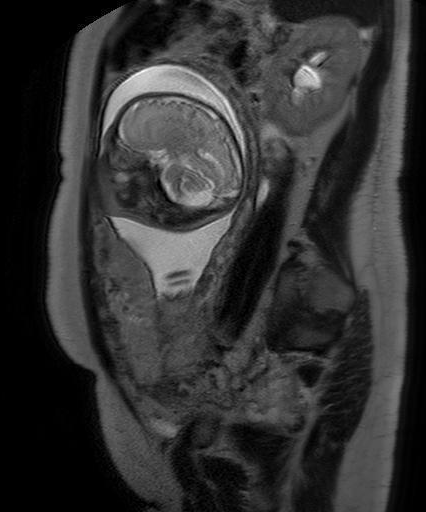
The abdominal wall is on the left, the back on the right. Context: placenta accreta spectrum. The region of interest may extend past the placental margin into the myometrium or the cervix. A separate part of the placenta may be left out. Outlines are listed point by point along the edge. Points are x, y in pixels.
MRI of the pelvis in pregnancy, sagittal plane, single-shot turbo spin echo.
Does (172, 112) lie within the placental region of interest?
No, it is outside.
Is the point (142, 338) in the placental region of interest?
Yes.
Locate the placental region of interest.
Placental region of interest: outline 90,206 149,276 160,311 166,299 192,296 218,239 236,223 213,301 212,360 206,375 187,389 150,395 117,369 92,277.